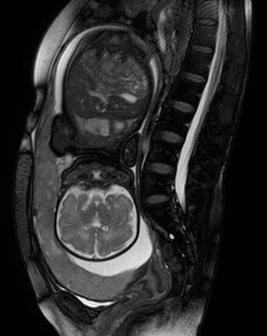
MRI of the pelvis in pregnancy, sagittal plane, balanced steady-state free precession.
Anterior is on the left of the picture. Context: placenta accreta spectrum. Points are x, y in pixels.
Fetal trunk: (112, 77).
Maternal vertebral body: (170, 119).
Fetal limb: (82, 141).
Fetal face or neck: (115, 157).
Fetal brain: (69, 210), (123, 232) and (85, 238).
Placenta: (59, 264).